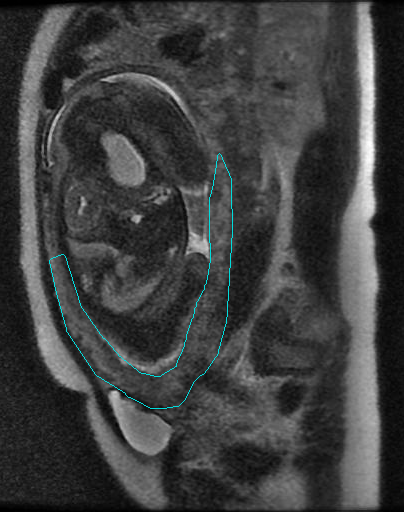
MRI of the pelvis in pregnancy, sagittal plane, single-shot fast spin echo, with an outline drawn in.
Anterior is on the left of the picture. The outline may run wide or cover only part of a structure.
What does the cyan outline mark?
The region of interest for placenta accreta. It fills about 5% of the picture. It spans about 50% of the picture's height.